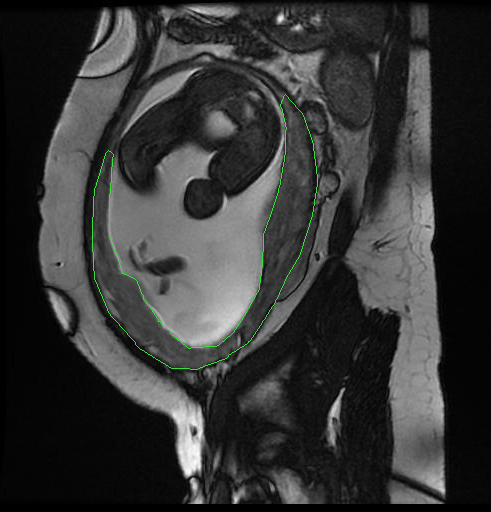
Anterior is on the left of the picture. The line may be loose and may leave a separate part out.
MRI of the pelvis in pregnancy, sagittal plane, balanced SSFP, with an outline drawn in.
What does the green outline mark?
The placenta accreta region of interest. It takes up about 5% of the picture's area. It spans about 55% of the picture's height.